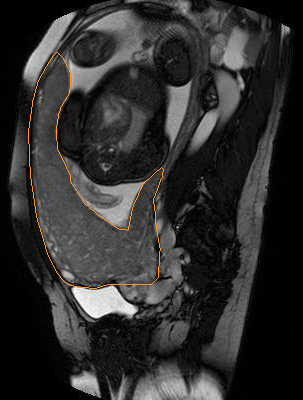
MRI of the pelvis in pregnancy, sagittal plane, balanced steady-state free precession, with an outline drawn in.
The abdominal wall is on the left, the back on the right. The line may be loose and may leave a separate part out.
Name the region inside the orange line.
The placental region of interest. From top to bottom the region covers roughly 60% of the picture. It fills about 10% of the picture.